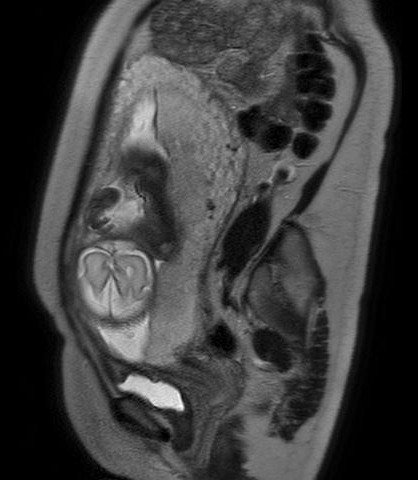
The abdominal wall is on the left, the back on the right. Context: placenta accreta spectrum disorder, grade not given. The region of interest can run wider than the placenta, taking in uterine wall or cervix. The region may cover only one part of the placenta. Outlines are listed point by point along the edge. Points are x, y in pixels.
Sagittal MRI of the gravid uterus, single-shot fast spin echo.
Position of the placental region of interest: outline 170,61 215,93 249,155 206,277 214,325 202,342 209,354 240,368 234,404 220,409 143,361 158,270 182,251 185,239 175,207 174,159 157,134 158,78.
Measurements: The region fills about 10% of the picture. It spans about 70% of the picture's height.